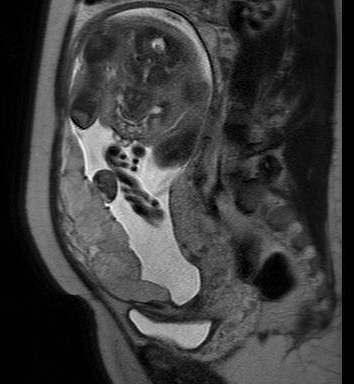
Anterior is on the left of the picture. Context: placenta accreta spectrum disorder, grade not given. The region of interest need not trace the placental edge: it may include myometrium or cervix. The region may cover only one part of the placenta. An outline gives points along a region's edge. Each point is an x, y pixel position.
Sagittal MRI of a pregnant patient, single-shot TSE.
From top to bottom the region of interest for placenta accreta covers roughly 50% of the picture.
Position of the region of interest for placenta accreta: outline (69, 131) (82, 157) (84, 175) (110, 217) (124, 228) (127, 239) (124, 246) (137, 260) (138, 279) (161, 285) (170, 302) (179, 307) (196, 296) (201, 280) (199, 268) (180, 251) (169, 192) (172, 183) (184, 173) (195, 171) (206, 206) (230, 246) (236, 278) (259, 295) (259, 300) (246, 314) (236, 318) (191, 319) (166, 315) (108, 292) (83, 271) (64, 238) (57, 203) (62, 150).